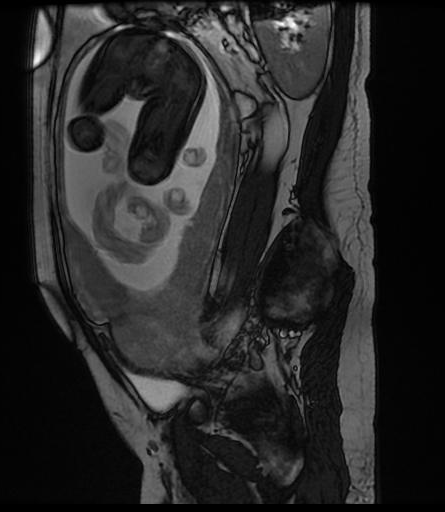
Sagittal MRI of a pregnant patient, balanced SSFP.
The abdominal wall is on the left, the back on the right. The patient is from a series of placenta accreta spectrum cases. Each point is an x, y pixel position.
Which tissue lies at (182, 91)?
Fetal limb.
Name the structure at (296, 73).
Maternal kidney.
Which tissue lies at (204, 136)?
Amniotic fluid.
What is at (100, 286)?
Placenta.